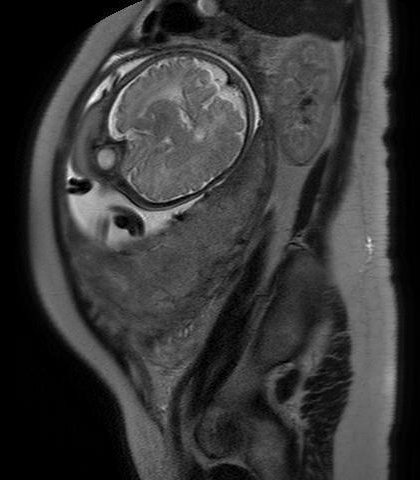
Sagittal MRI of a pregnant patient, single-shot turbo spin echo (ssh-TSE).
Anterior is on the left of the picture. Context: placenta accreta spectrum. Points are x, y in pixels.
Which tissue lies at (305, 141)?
Maternal kidney.
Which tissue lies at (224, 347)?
Iliopsoas muscle.
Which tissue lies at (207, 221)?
Placenta.
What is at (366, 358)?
Subcutaneous fat.
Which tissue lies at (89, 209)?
Amniotic fluid.